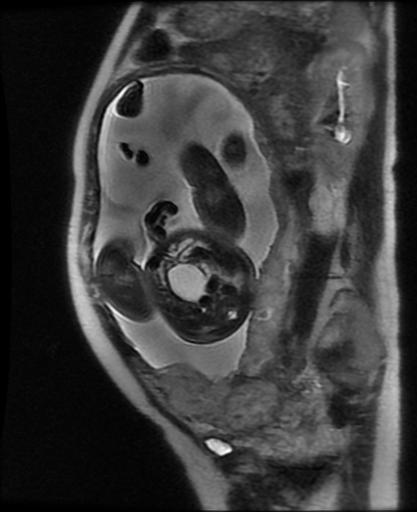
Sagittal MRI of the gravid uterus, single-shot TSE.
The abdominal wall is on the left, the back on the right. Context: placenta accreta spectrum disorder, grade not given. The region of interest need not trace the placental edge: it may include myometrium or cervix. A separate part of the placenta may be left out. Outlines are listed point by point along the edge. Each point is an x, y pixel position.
Position of the placental region of interest: outline (274, 170) (288, 192) (300, 237) (282, 333) (285, 400) (277, 419) (249, 434) (201, 427) (161, 403) (148, 388) (143, 369) (185, 365) (216, 385) (237, 374) (253, 318) (258, 278) (270, 248) (281, 235) (271, 188).
- The region takes up about 6% of the picture's area.
- It is at most about 20% as thick as it is long.